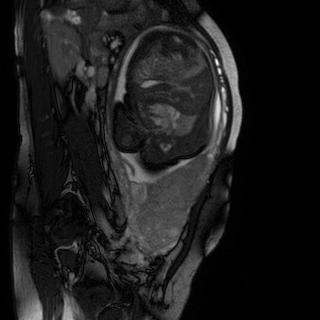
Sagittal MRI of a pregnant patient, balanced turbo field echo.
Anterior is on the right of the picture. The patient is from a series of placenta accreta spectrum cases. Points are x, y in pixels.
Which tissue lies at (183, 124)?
Fetal trunk.
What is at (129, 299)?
Hip or thigh muscle.
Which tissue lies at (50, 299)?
Gluteal muscle.
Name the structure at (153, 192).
Placenta.
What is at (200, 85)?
Fetal limb.